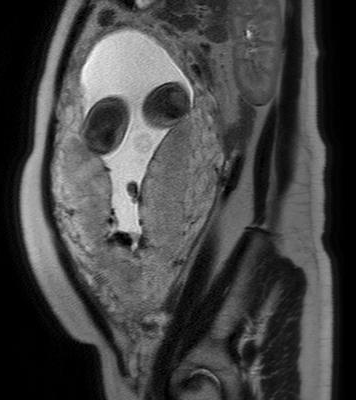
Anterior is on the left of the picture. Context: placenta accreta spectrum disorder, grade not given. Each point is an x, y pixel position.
MRI of the pelvis in pregnancy, sagittal plane, single-shot TSE.
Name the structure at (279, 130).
Paraspinal muscle.
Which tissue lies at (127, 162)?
Amniotic fluid.
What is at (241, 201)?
Iliopsoas muscle.
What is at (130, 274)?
Placenta.
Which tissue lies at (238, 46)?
Maternal kidney.